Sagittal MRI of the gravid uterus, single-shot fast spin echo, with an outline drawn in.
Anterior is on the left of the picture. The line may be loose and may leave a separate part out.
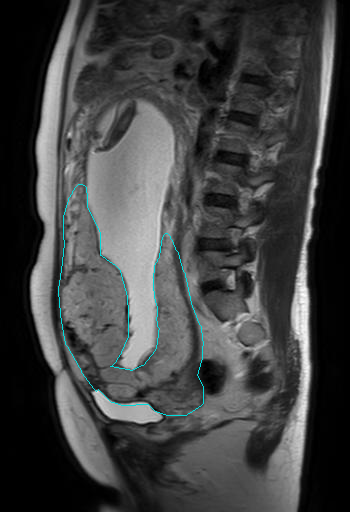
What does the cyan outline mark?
The placenta accreta region of interest. It takes up about 9% of the picture's area. It spans about 45% of the picture's height.